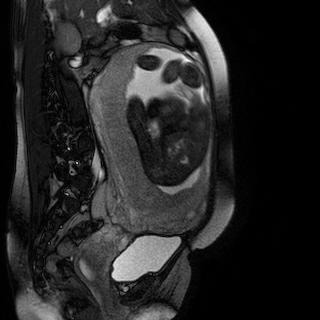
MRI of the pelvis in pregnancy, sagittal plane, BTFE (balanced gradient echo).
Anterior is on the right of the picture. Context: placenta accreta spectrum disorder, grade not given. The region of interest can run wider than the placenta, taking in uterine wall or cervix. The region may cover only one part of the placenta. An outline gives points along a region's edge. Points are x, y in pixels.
{"region of interest for placenta accreta": "outline 151,41 118,49 92,83 89,102 105,180 92,203 94,215 102,217 103,224 79,243 75,254 78,274 87,281 104,279 114,259 136,236 187,232 207,214 209,159 193,188 165,193 144,179 123,119 124,87 133,75 133,59"}
The region spans about 75% of the picture's height. It takes up about 12% of the picture's area.